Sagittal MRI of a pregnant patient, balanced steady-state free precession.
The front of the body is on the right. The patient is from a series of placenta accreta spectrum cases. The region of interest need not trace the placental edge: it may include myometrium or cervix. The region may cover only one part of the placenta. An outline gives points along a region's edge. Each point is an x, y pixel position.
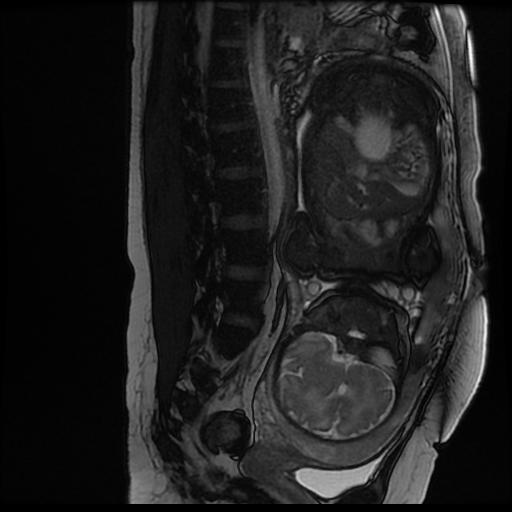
Position of the region of interest for placenta accreta: outline 446,154 436,185 434,207 443,241 443,263 427,292 404,404 385,427 370,438 353,444 332,444 291,428 276,412 273,394 262,379 255,389 258,439 242,461 246,473 265,477 300,466 356,466 380,452 418,403 466,275 466,251 453,205 452,175.
The region spans about 65% of the picture's height. It takes up about 4% of the picture's area.